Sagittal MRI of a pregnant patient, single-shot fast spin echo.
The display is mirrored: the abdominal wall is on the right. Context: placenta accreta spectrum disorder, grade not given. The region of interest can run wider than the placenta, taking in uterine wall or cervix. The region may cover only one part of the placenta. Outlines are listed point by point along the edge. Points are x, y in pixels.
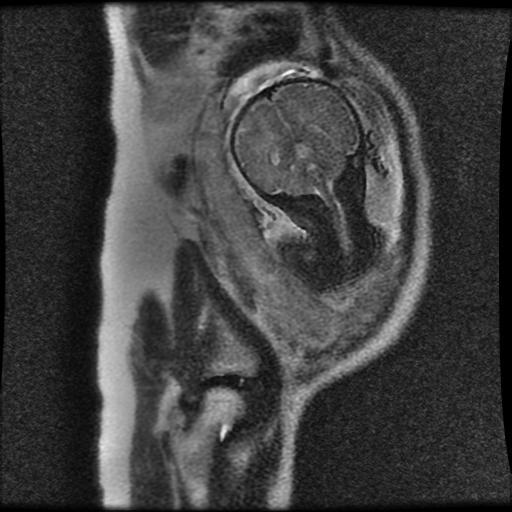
Placenta accreta region of interest: outline (226, 83) (199, 116) (194, 142) (206, 214) (266, 320) (301, 355) (343, 347) (380, 320) (403, 263) (364, 297) (336, 310) (280, 272) (225, 166) (220, 124).
Measurements: The region takes up about 5% of the picture's area.